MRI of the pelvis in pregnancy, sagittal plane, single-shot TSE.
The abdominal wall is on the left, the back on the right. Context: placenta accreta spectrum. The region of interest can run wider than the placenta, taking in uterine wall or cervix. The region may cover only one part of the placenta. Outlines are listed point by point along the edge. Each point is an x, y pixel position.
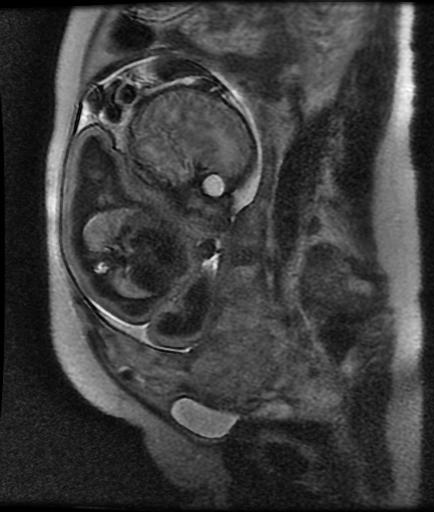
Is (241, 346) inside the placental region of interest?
Yes.
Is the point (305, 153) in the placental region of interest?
No, it is outside.
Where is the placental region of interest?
Placental region of interest: outline 262,194 269,196 267,286 278,333 276,392 233,413 185,395 150,395 119,377 92,315 107,329 155,349 189,352 208,327 225,242 238,215.